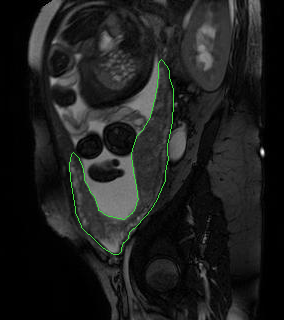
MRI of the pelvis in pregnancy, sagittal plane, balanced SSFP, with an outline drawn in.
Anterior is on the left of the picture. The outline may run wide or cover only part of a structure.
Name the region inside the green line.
The placenta accreta region of interest. It fills about 6% of the picture.